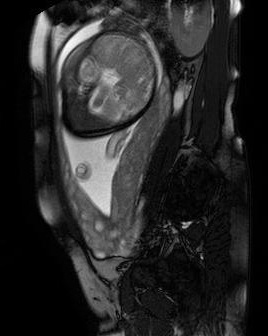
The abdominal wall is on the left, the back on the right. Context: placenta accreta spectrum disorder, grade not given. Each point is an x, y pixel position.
Placental MRI, sagittal, BTFE (balanced gradient echo).
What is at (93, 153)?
Amniotic fluid.
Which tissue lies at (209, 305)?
Gluteal muscle.
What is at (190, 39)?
Maternal kidney.
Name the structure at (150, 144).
Placenta.
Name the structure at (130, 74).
Fetal brain.